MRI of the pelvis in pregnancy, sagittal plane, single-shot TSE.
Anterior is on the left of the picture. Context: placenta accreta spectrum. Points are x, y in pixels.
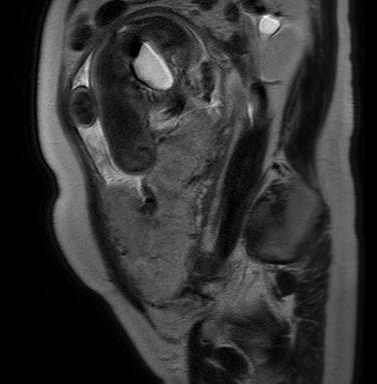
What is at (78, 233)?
Subcutaneous fat.
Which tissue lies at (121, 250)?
Placenta.
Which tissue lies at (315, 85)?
Paraspinal muscle.
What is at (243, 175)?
Iliopsoas muscle.
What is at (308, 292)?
Gluteal muscle.